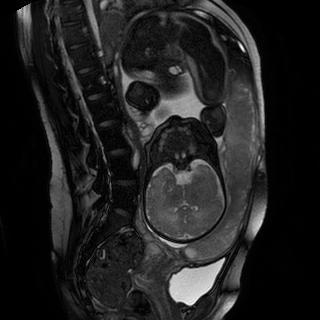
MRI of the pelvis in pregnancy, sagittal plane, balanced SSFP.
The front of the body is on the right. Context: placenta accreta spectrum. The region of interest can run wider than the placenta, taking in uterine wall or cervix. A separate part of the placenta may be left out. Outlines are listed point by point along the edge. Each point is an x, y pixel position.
Position of the placental region of interest: outline (233, 79) (224, 133) (230, 201) (223, 220) (212, 233) (181, 252) (184, 263) (212, 261) (228, 251) (241, 230) (261, 151) (254, 100) (249, 89).
Measurements: The region fills about 5% of the picture. At its thickest the region measures about 20% of its long extent.